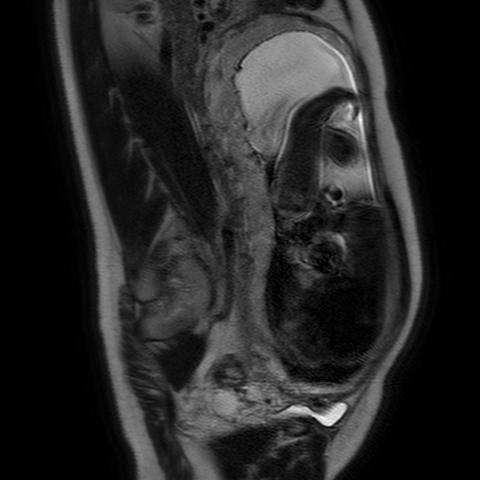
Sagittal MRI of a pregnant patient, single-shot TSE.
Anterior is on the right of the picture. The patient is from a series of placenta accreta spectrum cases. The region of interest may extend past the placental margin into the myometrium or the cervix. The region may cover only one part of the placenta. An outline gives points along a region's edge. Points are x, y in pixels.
- From top to bottom the placenta accreta region of interest covers roughly 70% of the picture.
- It takes up about 5% of the picture's area.
Placenta accreta region of interest: outline 277,12 235,24 212,43 200,97 208,143 236,219 242,313 253,333 267,345 262,277 272,249 275,217 258,159 246,141 231,82 240,59 256,43 280,31 314,34 352,56 347,43 330,24 302,13.